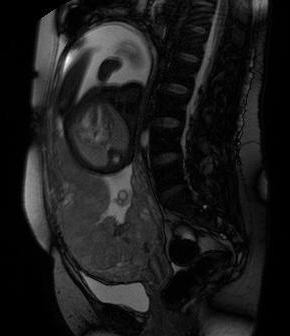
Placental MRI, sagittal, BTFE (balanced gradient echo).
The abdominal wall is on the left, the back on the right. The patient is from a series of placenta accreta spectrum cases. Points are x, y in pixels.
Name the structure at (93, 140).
Fetal brain.
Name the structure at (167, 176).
Maternal vertebral body.
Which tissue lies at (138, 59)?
Amniotic fluid.